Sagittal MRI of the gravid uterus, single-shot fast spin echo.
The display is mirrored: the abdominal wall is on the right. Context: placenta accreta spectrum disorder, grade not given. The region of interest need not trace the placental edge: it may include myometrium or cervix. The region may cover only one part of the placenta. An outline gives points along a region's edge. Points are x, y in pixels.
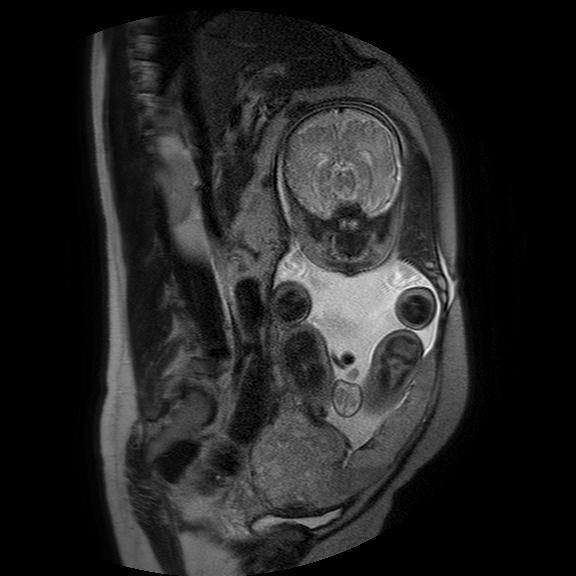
The placenta accreta region of interest fills about 4% of the picture. It spans about 30% of the picture's height.
Position of the placenta accreta region of interest: outline (434, 346) (402, 406) (388, 416) (372, 444) (356, 451) (345, 464) (344, 442) (330, 429) (302, 420) (284, 400) (273, 400) (249, 464) (226, 495) (234, 513) (252, 520) (265, 513) (308, 513) (339, 503) (371, 484) (405, 446) (426, 412) (433, 390).